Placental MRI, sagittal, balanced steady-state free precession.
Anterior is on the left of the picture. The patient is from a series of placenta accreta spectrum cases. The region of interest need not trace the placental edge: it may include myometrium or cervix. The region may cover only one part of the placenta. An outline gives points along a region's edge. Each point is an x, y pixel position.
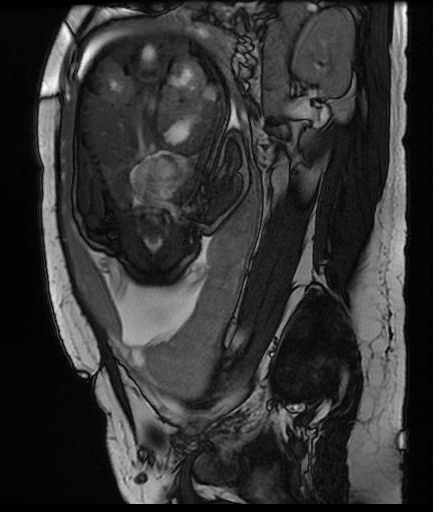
The region of interest for placenta accreta fills about 5% of the picture. From top to bottom the region covers roughly 45% of the picture.
{"region of interest for placenta accreta": "outline (258, 179) (248, 263) (222, 329) (206, 385) (191, 398) (139, 381) (120, 359) (106, 332) (81, 303) (65, 237) (62, 207) (105, 284) (119, 340) (149, 350) (165, 350) (186, 326) (206, 287) (207, 254) (214, 238) (240, 212)"}